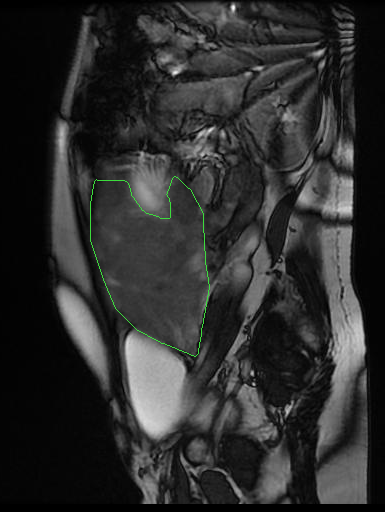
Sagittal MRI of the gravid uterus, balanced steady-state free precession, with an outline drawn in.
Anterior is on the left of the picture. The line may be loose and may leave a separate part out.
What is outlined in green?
The placenta accreta region of interest. From top to bottom the region covers roughly 35% of the picture. It is at most about 50% as thick as it is long.